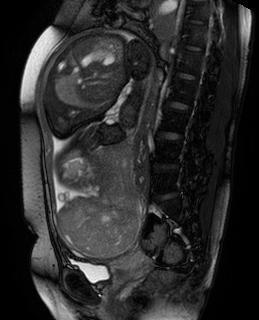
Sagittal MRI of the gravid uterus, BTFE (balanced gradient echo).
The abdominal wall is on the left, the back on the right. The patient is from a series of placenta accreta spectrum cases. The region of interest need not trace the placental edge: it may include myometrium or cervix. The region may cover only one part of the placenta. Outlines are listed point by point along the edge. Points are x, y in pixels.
The placenta accreta region of interest is at most about 40% as thick as it is long.
Position of the placenta accreta region of interest: outline (148, 119) (148, 205) (137, 244) (106, 263) (74, 255) (56, 228) (55, 216) (78, 198) (93, 202) (100, 195) (103, 176) (92, 153) (122, 144).